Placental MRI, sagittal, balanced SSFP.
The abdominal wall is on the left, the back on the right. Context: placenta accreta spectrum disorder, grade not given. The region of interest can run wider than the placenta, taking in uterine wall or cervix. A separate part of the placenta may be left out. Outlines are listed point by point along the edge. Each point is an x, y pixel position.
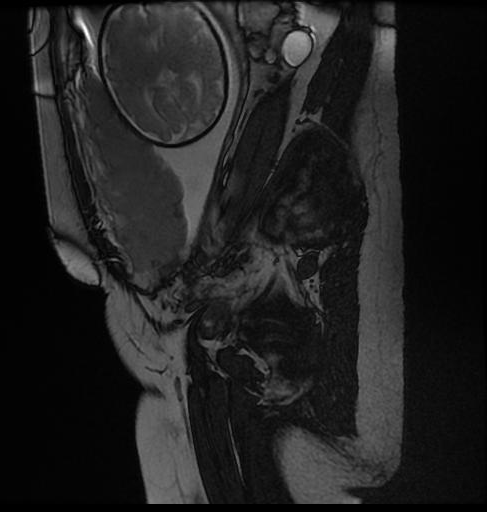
Position of the region of interest for placenta accreta: outline 87,71 100,82 112,111 178,183 183,240 147,286 128,272 105,234 87,186 70,102 70,90.
From top to bottom the region covers roughly 40% of the picture.